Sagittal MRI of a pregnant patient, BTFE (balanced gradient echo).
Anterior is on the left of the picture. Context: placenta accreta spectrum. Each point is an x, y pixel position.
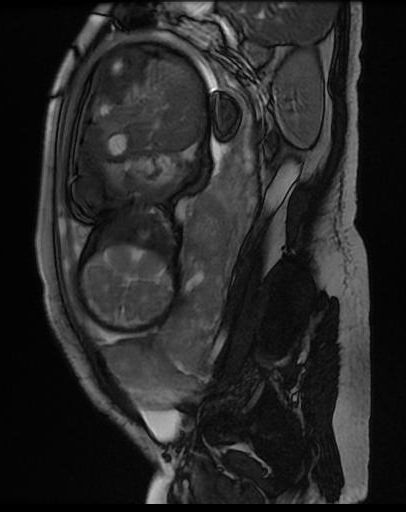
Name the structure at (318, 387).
Gluteal muscle.
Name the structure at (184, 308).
Placenta.
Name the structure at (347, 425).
Subcutaneous fat.
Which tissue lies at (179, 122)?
Fetal trunk.